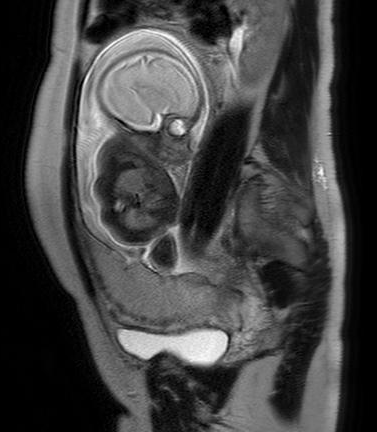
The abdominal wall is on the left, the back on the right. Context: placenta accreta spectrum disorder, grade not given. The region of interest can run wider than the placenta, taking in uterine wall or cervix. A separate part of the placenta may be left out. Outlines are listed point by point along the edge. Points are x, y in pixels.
MRI of the pelvis in pregnancy, sagittal plane, single-shot fast spin echo.
Placental region of interest: outline 84,229 113,248 127,269 141,265 162,278 192,272 228,288 238,304 234,317 225,326 181,331 143,330 118,321 99,287.
- At its thickest the region measures about 35% of its long extent.